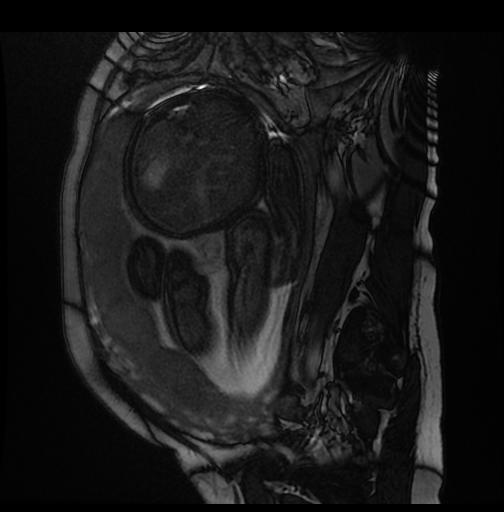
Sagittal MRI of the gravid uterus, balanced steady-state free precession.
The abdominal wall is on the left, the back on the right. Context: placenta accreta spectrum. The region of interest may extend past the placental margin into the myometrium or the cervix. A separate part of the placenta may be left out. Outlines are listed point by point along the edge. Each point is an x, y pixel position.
- At its thickest the region of interest for placenta accreta measures about 20% of its long extent.
- It takes up about 7% of the picture's area.
Region of interest for placenta accreta: outline 119,115 138,115 122,142 119,169 119,205 130,224 123,277 154,309 158,345 234,396 260,394 282,376 270,400 271,432 246,445 222,446 175,426 97,347 77,241 81,186 96,130.